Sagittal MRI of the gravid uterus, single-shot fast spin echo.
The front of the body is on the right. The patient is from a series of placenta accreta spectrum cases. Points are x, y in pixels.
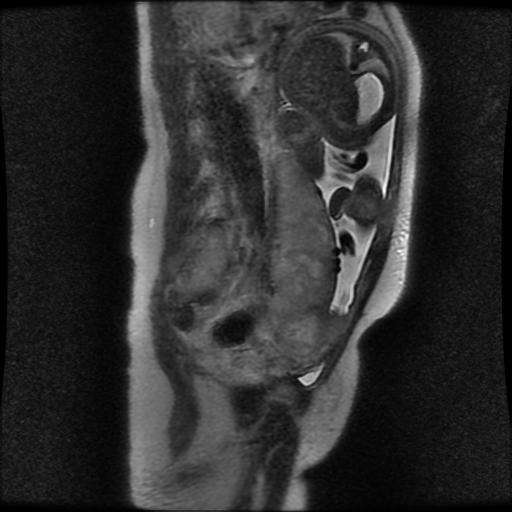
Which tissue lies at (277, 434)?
Hip or thigh muscle.
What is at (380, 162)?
Amniotic fluid.
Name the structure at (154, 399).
Subcutaneous fat.
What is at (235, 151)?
Iliopsoas muscle.